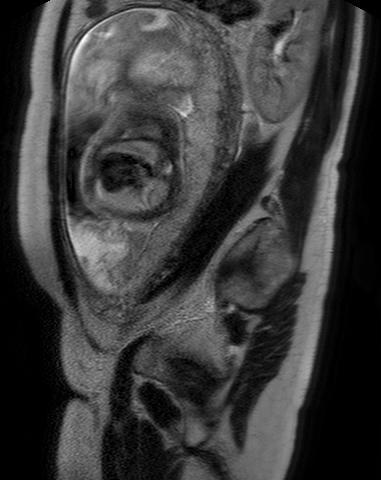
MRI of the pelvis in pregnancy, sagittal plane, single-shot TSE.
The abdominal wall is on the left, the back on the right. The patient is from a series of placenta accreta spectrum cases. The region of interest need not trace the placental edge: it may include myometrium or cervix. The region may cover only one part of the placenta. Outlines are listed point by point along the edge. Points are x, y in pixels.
At its thickest the placental region of interest measures about 15% of its long extent.
Placental region of interest: outline 196,22 207,23 224,41 234,67 240,96 235,154 175,264 135,301 121,299 160,220 187,195 187,119 196,108 200,78.